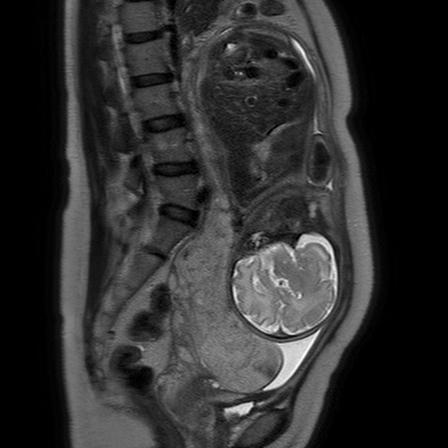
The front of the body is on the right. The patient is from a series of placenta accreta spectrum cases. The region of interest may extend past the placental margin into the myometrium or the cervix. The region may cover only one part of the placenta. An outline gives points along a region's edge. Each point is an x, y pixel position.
Sagittal MRI of a pregnant patient, single-shot TSE.
The placenta accreta region of interest takes up about 7% of the picture's area.
Position of the placenta accreta region of interest: outline 200,124 194,128 209,199 203,228 179,251 171,270 173,364 158,385 162,406 178,425 191,423 209,403 236,400 264,385 281,368 276,347 244,331 221,293 231,211.